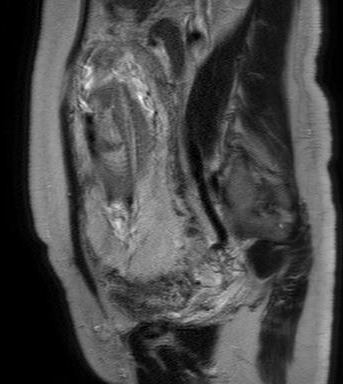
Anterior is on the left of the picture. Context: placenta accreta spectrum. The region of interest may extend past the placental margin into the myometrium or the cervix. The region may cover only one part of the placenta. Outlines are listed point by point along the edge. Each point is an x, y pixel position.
Placental MRI, sagittal.
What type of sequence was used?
Single-shot fast spin echo.
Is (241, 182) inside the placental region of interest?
No, it is outside.
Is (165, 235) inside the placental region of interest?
Yes.
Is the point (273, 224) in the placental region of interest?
No, it is outside.
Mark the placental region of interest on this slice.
Placental region of interest: outline (147, 73) (169, 105) (173, 142) (189, 208) (202, 245) (216, 262) (217, 275) (191, 301) (166, 298) (111, 279) (98, 265) (88, 244) (81, 212) (73, 153) (76, 114) (92, 187) (103, 205) (104, 216) (122, 239) (134, 236) (139, 213) (137, 189) (155, 153) (159, 134).